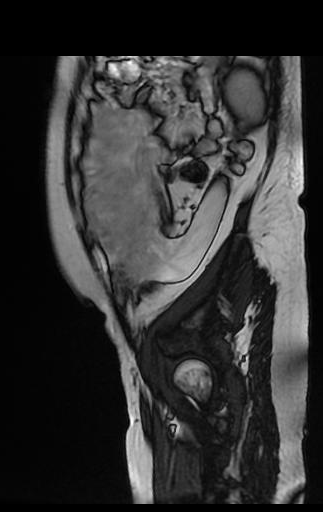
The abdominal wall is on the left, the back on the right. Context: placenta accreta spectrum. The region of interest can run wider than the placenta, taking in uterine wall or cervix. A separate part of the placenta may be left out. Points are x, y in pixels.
Sagittal MRI of the gravid uterus, balanced turbo field echo.
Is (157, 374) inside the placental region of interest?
No, it lies outside the region.
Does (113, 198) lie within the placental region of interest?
Yes, it lies within the region.
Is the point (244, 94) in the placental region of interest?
No.